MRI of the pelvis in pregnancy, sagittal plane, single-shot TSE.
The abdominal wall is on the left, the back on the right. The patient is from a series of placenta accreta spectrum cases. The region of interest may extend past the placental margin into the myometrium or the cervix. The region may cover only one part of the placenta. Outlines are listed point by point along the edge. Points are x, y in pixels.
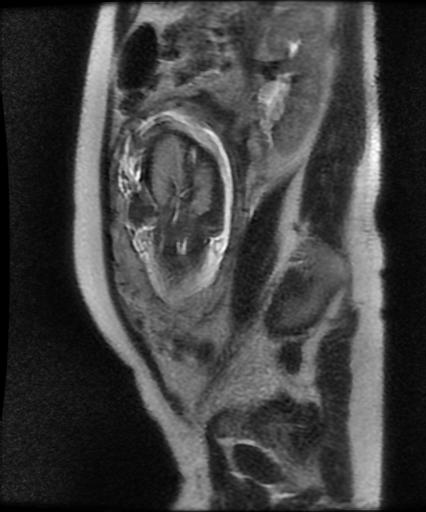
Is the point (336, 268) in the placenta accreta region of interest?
No, it lies outside the region.
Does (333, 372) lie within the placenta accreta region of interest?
No, it is outside.
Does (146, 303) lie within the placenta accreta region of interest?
Yes, it is inside.
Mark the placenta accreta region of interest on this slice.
Placenta accreta region of interest: outline (119, 226) (124, 227) (138, 265) (152, 288) (170, 307) (191, 301) (210, 286) (224, 285) (207, 311) (181, 340) (157, 333) (133, 310) (119, 286) (116, 260).